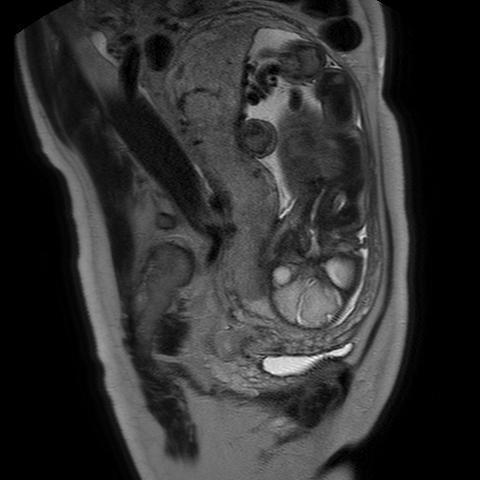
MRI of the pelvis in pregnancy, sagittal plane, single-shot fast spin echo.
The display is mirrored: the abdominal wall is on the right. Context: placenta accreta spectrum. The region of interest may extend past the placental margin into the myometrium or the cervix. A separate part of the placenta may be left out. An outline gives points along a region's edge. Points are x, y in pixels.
- At its thickest the placental region of interest measures about 25% of its long extent.
Placental region of interest: outline 255,7 204,17 183,33 167,86 173,115 208,177 221,216 224,256 215,276 226,312 243,325 268,328 276,322 258,286 256,259 276,197 268,171 239,145 236,126 250,35 275,20.